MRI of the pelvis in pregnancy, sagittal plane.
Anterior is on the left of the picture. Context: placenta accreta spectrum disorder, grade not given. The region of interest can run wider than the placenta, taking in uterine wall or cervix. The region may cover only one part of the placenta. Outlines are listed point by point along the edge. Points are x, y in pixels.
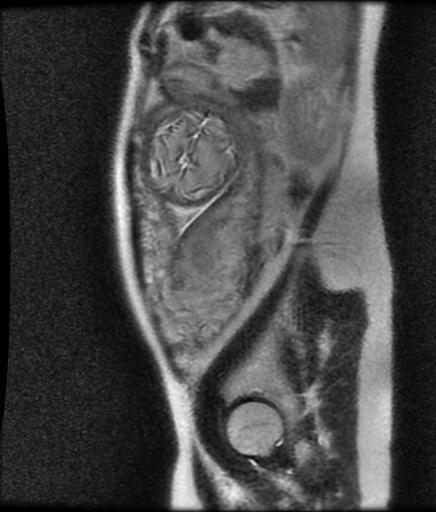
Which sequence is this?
Single-shot turbo spin echo.
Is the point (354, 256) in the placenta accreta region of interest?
No, it lies outside the region.
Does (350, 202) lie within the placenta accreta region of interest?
No, it lies outside the region.
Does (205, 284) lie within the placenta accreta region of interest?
Yes.
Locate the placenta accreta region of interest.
Placenta accreta region of interest: outline 253,166 260,180 244,293 217,331 188,347 162,334 151,297 180,236.